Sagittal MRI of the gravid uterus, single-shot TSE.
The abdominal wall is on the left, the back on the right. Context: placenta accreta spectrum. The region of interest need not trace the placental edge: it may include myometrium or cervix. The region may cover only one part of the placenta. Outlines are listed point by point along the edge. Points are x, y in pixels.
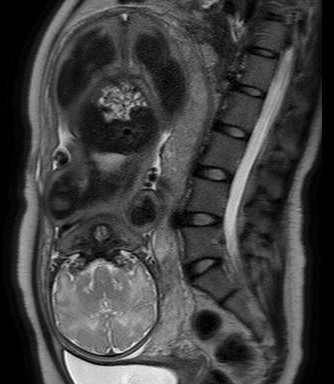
Position of the region of interest for placenta accreta: outline (172, 16) (185, 25) (200, 47) (212, 98) (208, 122) (173, 221) (182, 277) (194, 306) (189, 320) (190, 338) (210, 361) (207, 372) (198, 378) (185, 366) (173, 361) (140, 356) (157, 333) (165, 303) (151, 244) (163, 213) (164, 198) (158, 188) (163, 172) (161, 157) (189, 103) (190, 76) (171, 25).
The region is at most about 10% as thick as it is long.